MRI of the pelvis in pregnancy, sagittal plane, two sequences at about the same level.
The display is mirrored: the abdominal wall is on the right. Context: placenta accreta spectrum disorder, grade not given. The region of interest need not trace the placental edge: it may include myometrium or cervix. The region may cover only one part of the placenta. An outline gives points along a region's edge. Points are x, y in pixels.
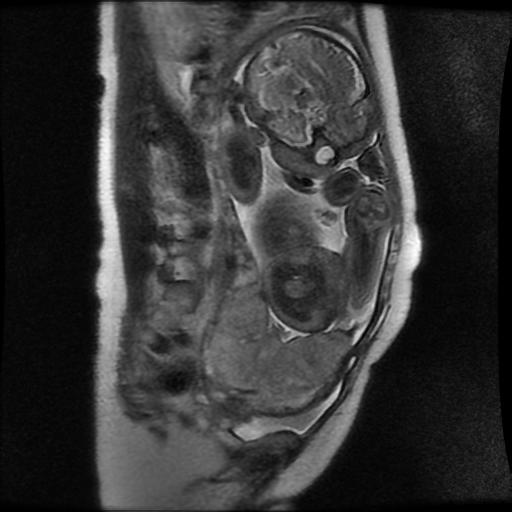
Image 1, single-shot turbo spin echo (ssh-TSE): region of interest for placenta accreta, outline 231,218 223,288 201,344 211,398 240,416 287,414 310,406 334,383 351,351 353,332 294,338 283,344 267,326 258,265 244,233.
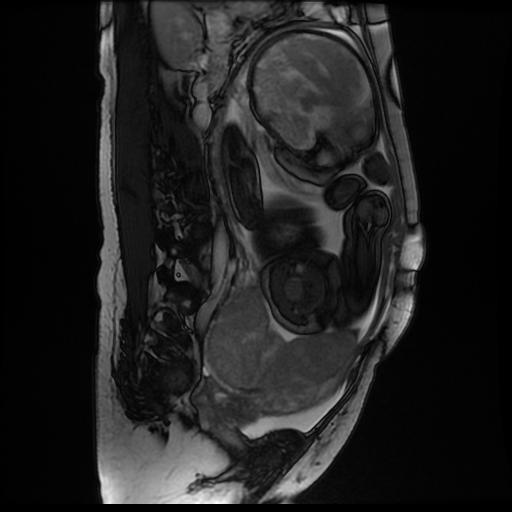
Image 2, balanced SSFP: region of interest, outline 230,235 236,254 230,282 207,330 202,374 189,401 199,420 214,427 320,401 343,379 357,338 357,331 322,335 287,347 271,338 248,258.